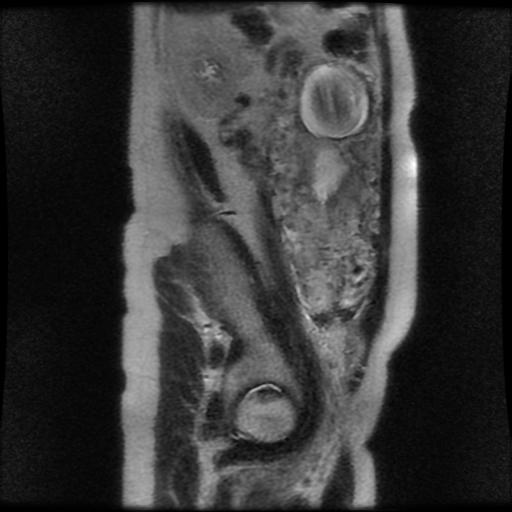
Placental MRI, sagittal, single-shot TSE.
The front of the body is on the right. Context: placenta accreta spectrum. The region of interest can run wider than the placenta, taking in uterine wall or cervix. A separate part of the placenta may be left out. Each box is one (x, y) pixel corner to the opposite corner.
Placental region of interest: box (271, 118) to (380, 316).
Measurements: At its thickest the region measures about 40% of its long extent. From top to bottom the region covers roughly 40% of the picture.